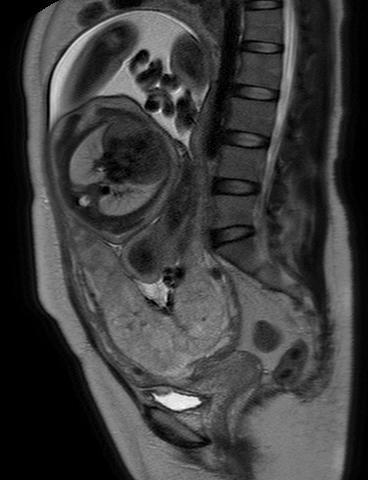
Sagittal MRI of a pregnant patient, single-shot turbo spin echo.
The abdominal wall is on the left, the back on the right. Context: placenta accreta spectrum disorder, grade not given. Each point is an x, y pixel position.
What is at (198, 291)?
Placenta.
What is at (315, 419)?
Subcutaneous fat.